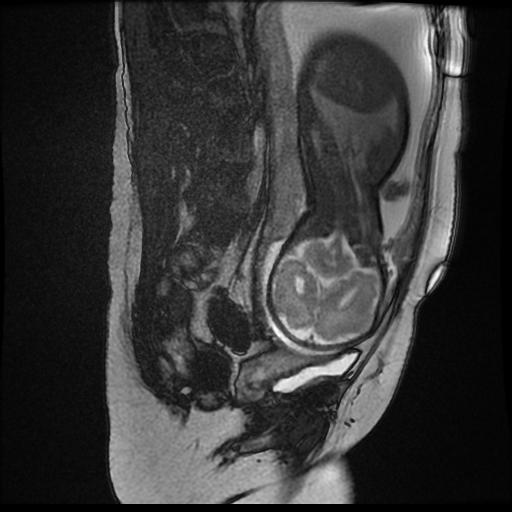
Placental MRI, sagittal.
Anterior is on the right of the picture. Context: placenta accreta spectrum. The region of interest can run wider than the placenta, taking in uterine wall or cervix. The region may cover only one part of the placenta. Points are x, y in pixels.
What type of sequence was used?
Balanced SSFP.
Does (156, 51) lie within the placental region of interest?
No, it is outside.
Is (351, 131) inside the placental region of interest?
No.
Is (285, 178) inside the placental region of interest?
Yes.